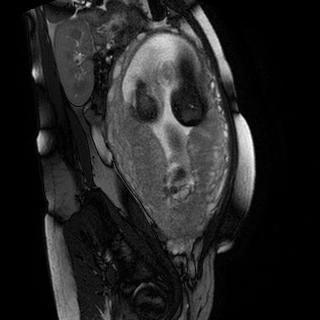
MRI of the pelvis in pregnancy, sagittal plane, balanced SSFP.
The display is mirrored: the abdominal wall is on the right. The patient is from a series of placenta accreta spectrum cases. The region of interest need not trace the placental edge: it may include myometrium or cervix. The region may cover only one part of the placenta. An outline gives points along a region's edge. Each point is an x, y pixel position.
Position of the placental region of interest: outline 119,101 106,106 106,142 113,163 164,234 168,249 172,253 186,251 208,222 226,183 229,137 222,114 214,105 202,123 189,131 195,187 187,199 173,202 165,193 160,145 134,117 130,106.
- The region spans about 50% of the picture's height.
- It takes up about 9% of the picture's area.